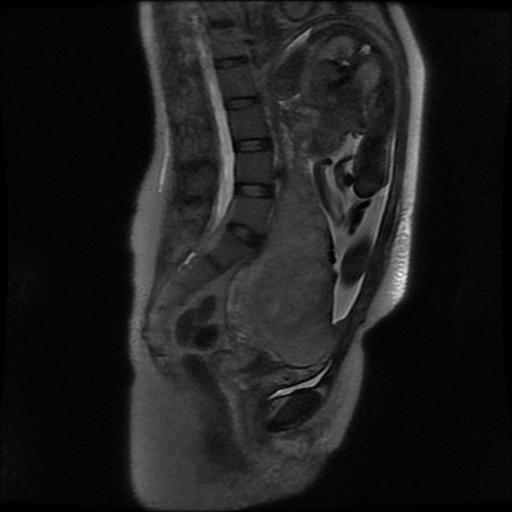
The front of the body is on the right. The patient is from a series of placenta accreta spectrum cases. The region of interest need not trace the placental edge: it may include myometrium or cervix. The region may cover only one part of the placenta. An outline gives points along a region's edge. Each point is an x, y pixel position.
Sagittal MRI of a pregnant patient, single-shot TSE.
{"region of interest for placenta accreta": "outline 292,146 282,146 282,183 263,250 231,282 227,313 243,348 213,354 220,377 240,393 315,374 348,328 348,320 338,326 329,320 330,234"}
The region takes up about 7% of the picture's area.